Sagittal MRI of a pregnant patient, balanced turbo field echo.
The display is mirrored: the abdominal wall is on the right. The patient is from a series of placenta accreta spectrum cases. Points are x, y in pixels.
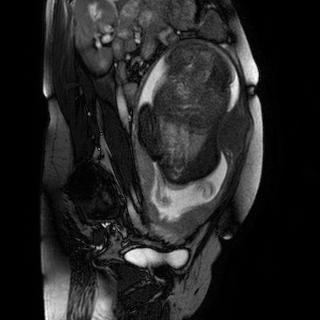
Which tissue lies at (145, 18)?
Maternal bowel.
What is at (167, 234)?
Placenta.
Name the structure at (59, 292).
Subcutaneous fat.
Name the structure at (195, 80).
Fetal trunk.
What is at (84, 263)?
Gluteal muscle.